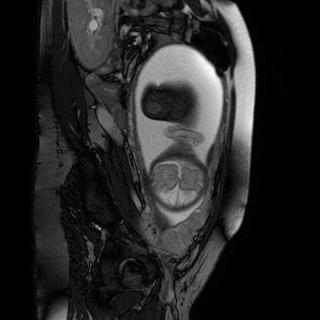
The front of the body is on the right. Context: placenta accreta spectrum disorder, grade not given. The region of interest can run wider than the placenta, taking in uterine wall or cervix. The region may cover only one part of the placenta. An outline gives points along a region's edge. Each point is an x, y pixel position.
Sagittal MRI of a pregnant patient, balanced steady-state free precession.
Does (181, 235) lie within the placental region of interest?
Yes.
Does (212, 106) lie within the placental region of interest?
No, it lies outside the region.
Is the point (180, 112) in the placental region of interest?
No, it lies outside the region.
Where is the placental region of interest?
Placental region of interest: outline 210,192 190,214 168,227 156,217 155,208 146,204 144,224 147,237 158,251 177,256 189,245 205,218.